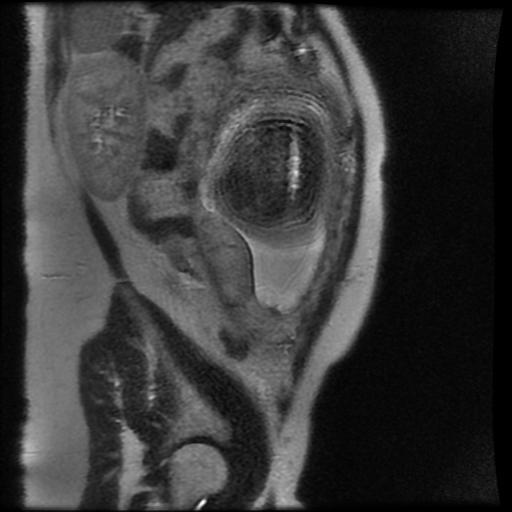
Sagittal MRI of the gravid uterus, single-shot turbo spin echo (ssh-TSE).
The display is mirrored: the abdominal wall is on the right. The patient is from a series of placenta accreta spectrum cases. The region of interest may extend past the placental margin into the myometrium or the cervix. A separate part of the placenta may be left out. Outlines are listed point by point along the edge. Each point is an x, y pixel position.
Position of the region of interest for placenta accreta: outline 197,203 196,236 214,291 229,319 257,341 286,343 313,317 312,295 308,291 288,312 274,311 257,300 253,251 239,234.
From top to bottom the region covers roughly 25% of the picture. It is at most about 30% as thick as it is long.